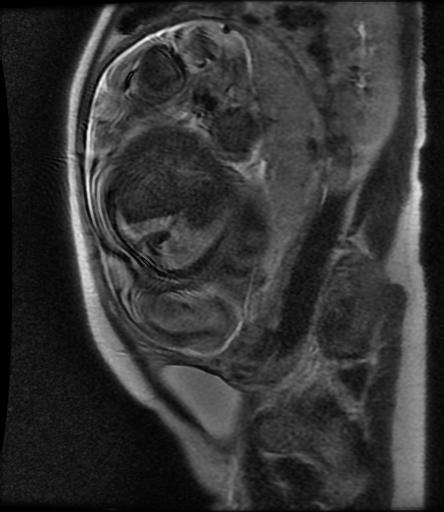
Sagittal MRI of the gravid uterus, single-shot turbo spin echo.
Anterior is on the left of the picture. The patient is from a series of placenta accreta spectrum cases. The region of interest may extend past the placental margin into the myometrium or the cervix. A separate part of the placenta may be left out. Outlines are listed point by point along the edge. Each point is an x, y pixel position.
- The placenta accreta region of interest spans about 70% of the picture's height.
Placenta accreta region of interest: outline 253,30 275,34 297,61 314,95 323,128 324,177 321,201 284,293 270,359 257,376 242,385 201,366 227,351 237,338 253,304 253,277 275,240 266,184 265,112 250,42.